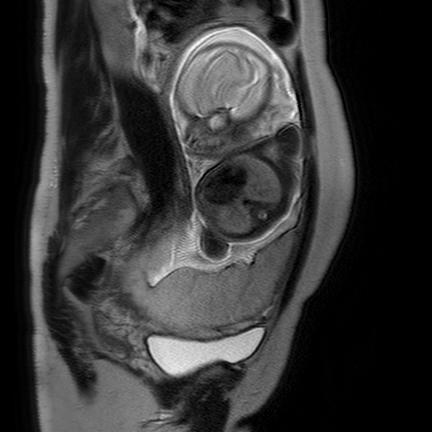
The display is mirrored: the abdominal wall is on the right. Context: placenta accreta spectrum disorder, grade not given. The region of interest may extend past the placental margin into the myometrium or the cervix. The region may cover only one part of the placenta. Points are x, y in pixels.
Placental MRI, sagittal, single-shot turbo spin echo (ssh-TSE).
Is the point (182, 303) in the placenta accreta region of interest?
Yes, it lies within the region.
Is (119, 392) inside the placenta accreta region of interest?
No, it is outside.
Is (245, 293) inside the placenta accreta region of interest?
Yes, it lies within the region.